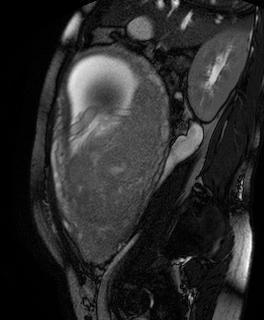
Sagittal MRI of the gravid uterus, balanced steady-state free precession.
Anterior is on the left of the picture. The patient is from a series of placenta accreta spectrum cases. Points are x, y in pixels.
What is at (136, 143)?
Placenta.
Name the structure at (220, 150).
Paraspinal muscle.
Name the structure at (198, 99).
Maternal kidney.
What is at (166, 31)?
Maternal bowel.
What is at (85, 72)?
Amniotic fluid.